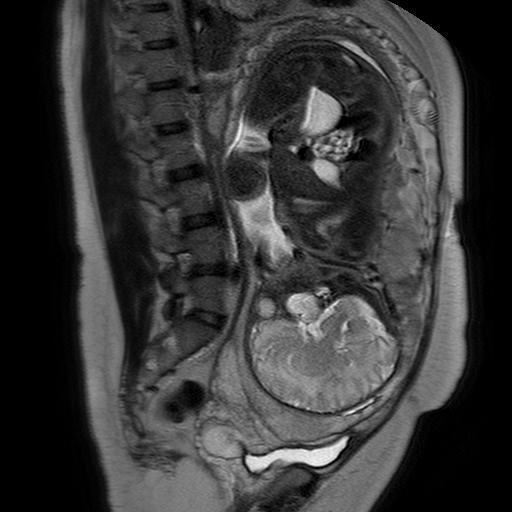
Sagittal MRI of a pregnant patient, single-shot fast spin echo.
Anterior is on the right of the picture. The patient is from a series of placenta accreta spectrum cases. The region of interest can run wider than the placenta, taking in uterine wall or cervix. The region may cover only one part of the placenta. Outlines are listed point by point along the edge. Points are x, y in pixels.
Measurements: The region of interest for placenta accreta fills about 5% of the picture.
Region of interest for placenta accreta: outline 393,166 395,216 376,258 377,270 397,300 404,343 402,366 378,396 365,409 355,413 301,417 270,400 256,387 246,367 241,344 244,311 252,284 250,262 244,253 246,275 219,356 213,387 221,407 238,425 239,432 253,444 269,447 328,442 341,429 372,414 406,371 427,314 429,232.